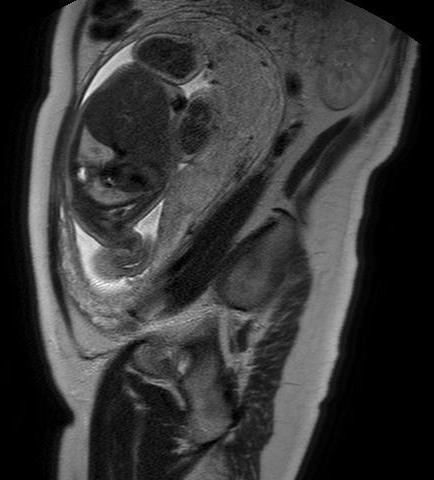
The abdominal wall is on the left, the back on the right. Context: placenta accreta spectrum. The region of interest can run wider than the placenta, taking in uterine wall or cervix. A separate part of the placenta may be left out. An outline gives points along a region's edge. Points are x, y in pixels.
MRI of the pelvis in pregnancy, sagittal plane, single-shot turbo spin echo.
Position of the placental region of interest: outline 196,9 213,9 261,39 277,66 283,111 265,161 204,219 162,271 149,277 175,178 212,150 229,113 208,49 183,35 148,31 153,21.
- The region takes up about 7% of the picture's area.